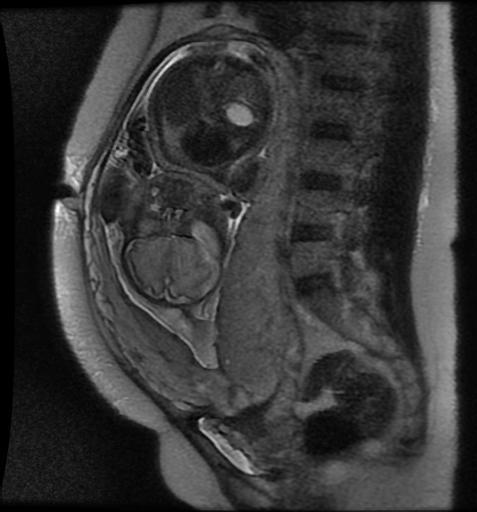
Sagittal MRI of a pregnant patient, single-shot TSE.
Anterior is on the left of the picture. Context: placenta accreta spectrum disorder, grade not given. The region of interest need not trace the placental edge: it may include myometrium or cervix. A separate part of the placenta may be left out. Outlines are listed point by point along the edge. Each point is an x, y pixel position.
Position of the placenta accreta region of interest: outline (269, 47) (293, 69) (295, 150) (282, 190) (275, 263) (298, 335) (291, 403) (297, 438) (290, 463) (259, 467) (207, 424) (208, 407) (184, 405) (153, 385) (104, 322) (89, 285) (88, 215) (102, 225) (108, 266) (121, 292) (200, 365) (215, 369) (225, 277) (244, 219) (272, 168) (280, 104).
The region fills about 11% of the picture. It spans about 80% of the picture's height.